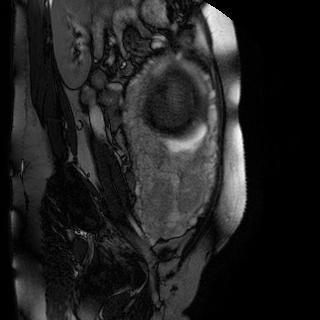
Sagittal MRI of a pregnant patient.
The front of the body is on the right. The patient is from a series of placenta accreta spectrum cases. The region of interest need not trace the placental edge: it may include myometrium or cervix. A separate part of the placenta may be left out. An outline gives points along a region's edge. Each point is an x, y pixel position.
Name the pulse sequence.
Balanced steady-state free precession.
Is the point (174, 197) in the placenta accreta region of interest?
Yes, it is inside.
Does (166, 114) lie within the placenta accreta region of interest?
No, it is outside.
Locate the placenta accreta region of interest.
Placenta accreta region of interest: outline 138,76 124,104 125,130 134,171 136,215 154,243 161,237 183,235 198,220 212,194 217,130 208,133 192,153 189,148 174,153 166,149 143,123 142,80.